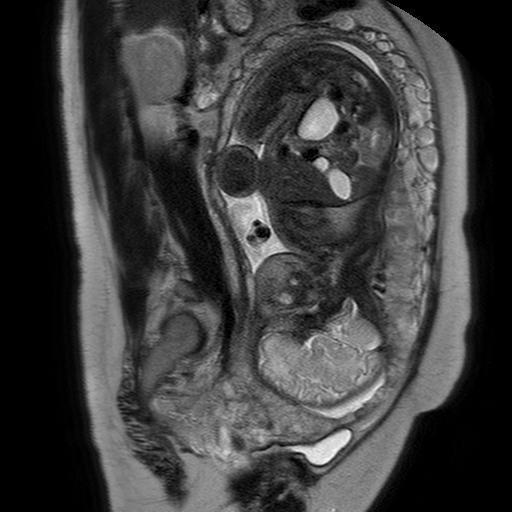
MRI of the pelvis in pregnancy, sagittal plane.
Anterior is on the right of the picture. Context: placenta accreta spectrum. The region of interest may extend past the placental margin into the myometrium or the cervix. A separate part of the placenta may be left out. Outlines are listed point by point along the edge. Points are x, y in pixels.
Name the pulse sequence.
Single-shot turbo spin echo (ssh-TSE).
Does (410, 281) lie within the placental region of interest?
Yes, it is inside.
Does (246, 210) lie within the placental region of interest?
No, it is outside.
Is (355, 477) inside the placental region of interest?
No, it lies outside the region.
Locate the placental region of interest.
Placental region of interest: outline 399,158 391,208 391,239 395,254 391,293 391,364 385,380 366,406 340,416 321,415 297,408 261,384 250,365 250,277 239,257 247,302 237,335 232,380 244,409 268,430 295,440 325,437 373,404 394,380 409,351 422,320 427,278 409,182.